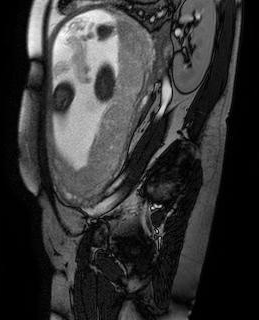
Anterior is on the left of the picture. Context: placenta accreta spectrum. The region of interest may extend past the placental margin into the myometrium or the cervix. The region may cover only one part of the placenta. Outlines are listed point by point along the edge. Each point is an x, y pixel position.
Sagittal MRI of the gravid uterus, balanced steady-state free precession.
Position of the placenta accreta region of interest: outline 121,11 140,23 154,42 153,102 134,130 119,171 100,201 89,206 68,205 59,198 53,184 48,141 71,170 82,172 89,166 88,157 119,86.
- The region takes up about 9% of the picture's area.